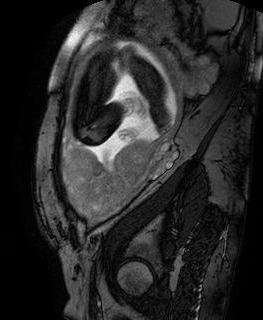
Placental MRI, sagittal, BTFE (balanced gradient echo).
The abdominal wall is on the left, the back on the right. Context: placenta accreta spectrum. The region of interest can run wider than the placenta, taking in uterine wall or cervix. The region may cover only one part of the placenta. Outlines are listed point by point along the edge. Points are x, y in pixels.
Position of the placenta accreta region of interest: outline 170,133 171,142 147,184 108,220 86,226 69,201 63,177 63,163 70,149 86,149 113,176 117,157 129,145.
- From top to bottom the region covers roughly 30% of the picture.